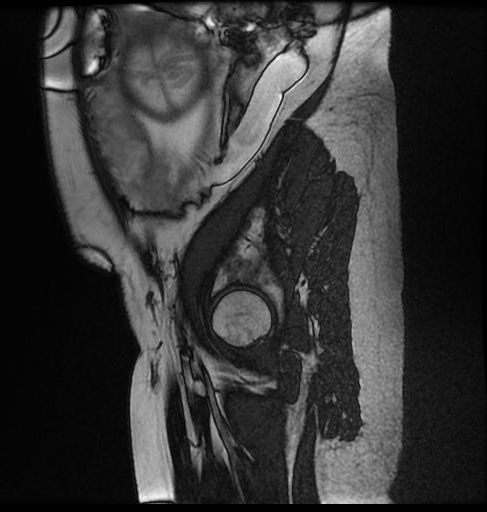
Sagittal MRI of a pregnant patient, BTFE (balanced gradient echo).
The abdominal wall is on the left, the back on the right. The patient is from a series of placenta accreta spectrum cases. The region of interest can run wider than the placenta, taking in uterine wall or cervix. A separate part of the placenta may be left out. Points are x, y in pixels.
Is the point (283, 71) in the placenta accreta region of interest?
No.
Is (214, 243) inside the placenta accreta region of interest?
No, it lies outside the region.
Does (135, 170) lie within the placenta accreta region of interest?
Yes, it lies within the region.